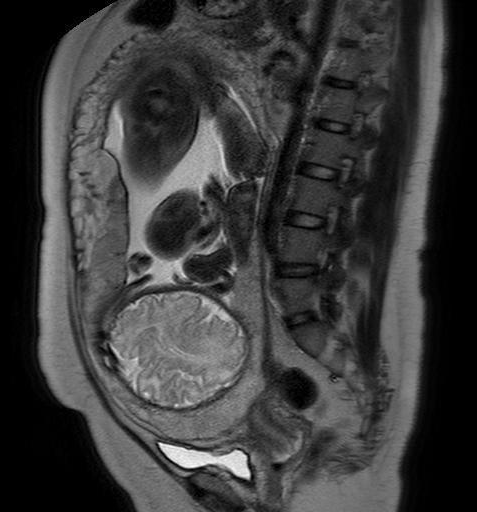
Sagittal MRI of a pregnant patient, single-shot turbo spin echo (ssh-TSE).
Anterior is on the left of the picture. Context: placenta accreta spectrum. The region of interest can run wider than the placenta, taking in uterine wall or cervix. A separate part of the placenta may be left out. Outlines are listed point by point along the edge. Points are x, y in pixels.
The region of interest for placenta accreta spans about 60% of the picture's height.
{"region of interest for placenta accreta": "outline 102,153 119,170 125,201 125,263 92,318 104,368 135,399 177,415 215,402 246,372 249,332 235,305 233,278 246,266 259,238 267,313 262,353 266,381 284,409 303,424 292,457 275,461 255,441 187,445 128,418 114,401 85,348 74,283 70,214 70,172"}